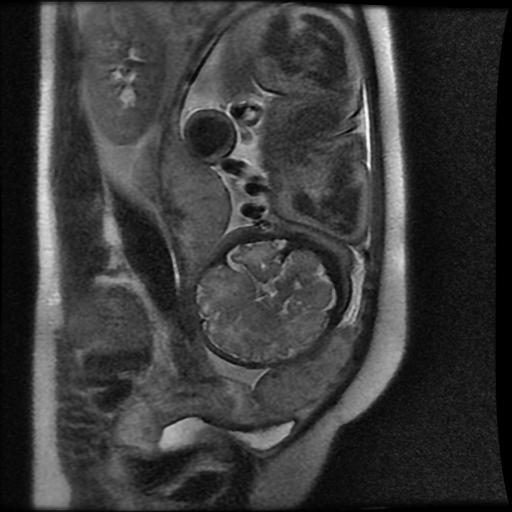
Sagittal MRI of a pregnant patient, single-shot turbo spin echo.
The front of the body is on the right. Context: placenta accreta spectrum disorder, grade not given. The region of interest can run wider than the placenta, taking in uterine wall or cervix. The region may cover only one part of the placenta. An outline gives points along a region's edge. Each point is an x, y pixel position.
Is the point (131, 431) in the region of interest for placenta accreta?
No, it lies outside the region.
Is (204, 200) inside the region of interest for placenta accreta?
Yes.
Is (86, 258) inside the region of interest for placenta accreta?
No, it lies outside the region.
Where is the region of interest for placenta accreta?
Region of interest for placenta accreta: outline 175,133 165,142 161,185 183,276 185,338 205,412 208,418 258,429 296,418 332,385 344,367 353,329 329,336 308,360 273,367 250,390 217,368 199,335 195,282 225,227 229,196 222,183 183,149.